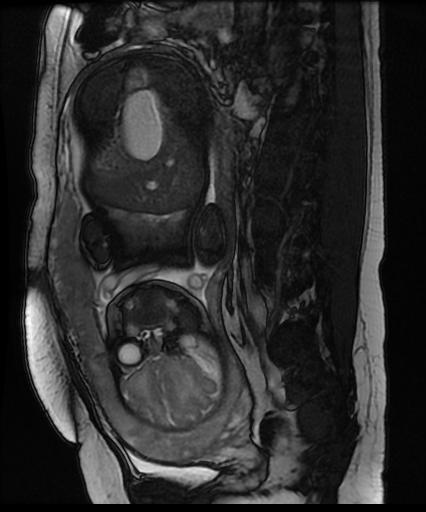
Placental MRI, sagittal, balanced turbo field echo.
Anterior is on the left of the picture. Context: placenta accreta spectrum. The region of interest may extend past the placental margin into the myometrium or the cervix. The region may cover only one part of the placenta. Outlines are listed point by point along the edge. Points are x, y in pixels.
Measurements: The region of interest for placenta accreta fills about 5% of the picture.
Region of interest for placenta accreta: outline (61, 178) (72, 191) (76, 239) (86, 269) (90, 306) (121, 409) (140, 422) (170, 431) (196, 428) (212, 419) (227, 403) (231, 374) (227, 336) (232, 342) (249, 399) (227, 440) (212, 454) (182, 463) (156, 461) (141, 455) (105, 425) (50, 279) (50, 245).